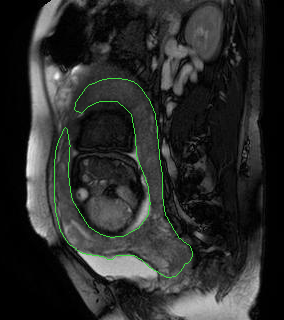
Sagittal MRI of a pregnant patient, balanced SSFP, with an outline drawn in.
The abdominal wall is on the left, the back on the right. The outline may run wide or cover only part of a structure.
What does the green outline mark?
The placenta accreta region of interest. It spans about 60% of the picture's height. It takes up about 9% of the picture's area.